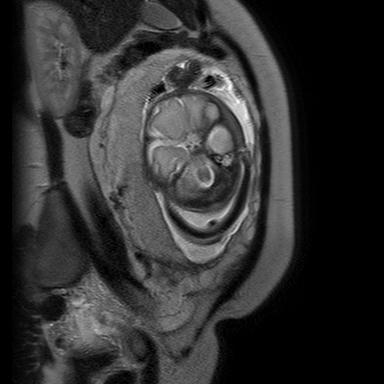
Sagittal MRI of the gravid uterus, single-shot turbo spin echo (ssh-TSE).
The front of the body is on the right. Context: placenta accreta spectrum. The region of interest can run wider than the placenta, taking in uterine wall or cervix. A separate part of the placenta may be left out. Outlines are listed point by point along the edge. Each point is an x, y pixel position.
Measurements: The region of interest for placenta accreta fills about 8% of the picture. It spans about 65% of the picture's height.
Region of interest for placenta accreta: outline (187, 48) (157, 51) (102, 96) (90, 150) (97, 182) (133, 254) (164, 285) (195, 293) (208, 291) (208, 284) (171, 237) (143, 178) (138, 155) (142, 106) (150, 86) (180, 59) (213, 60).